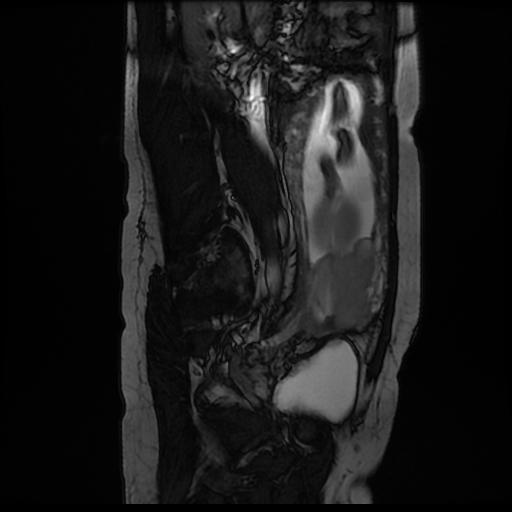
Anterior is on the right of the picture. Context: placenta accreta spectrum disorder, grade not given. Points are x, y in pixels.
Sagittal MRI of the gravid uterus, balanced steady-state free precession.
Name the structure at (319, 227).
Amniotic fluid.
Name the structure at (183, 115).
Paraspinal muscle.
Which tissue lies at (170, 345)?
Gluteal muscle.
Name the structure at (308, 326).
Placenta.
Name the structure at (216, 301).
Hip bone.